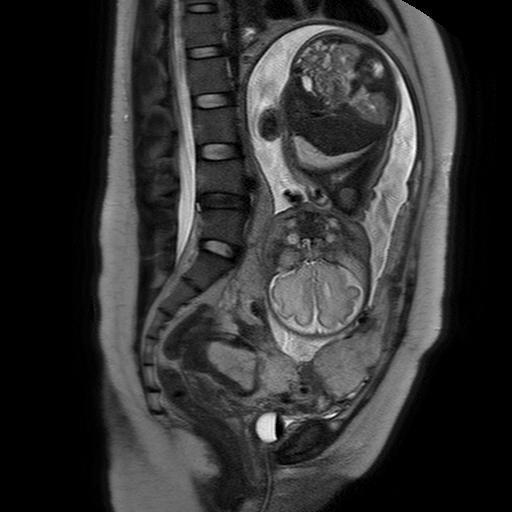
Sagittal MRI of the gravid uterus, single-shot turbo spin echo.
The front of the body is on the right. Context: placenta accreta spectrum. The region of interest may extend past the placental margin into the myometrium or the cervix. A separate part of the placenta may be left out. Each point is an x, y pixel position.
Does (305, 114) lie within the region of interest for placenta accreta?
No.
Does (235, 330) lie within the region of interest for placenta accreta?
Yes.